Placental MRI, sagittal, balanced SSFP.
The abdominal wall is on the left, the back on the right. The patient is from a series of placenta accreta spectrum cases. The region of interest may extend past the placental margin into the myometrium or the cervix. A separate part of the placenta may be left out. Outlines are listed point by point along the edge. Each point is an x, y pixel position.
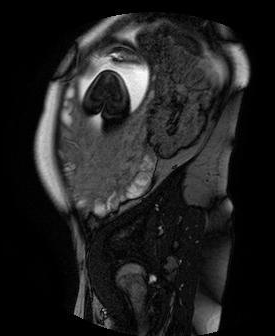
- The region of interest for placenta accreta fills about 6% of the picture.
- It spans about 35% of the picture's height.
Position of the region of interest for placenta accreta: outline 150,92 141,160 128,189 110,203 87,200 75,190 57,150 64,115 75,102 95,131 108,137 125,124.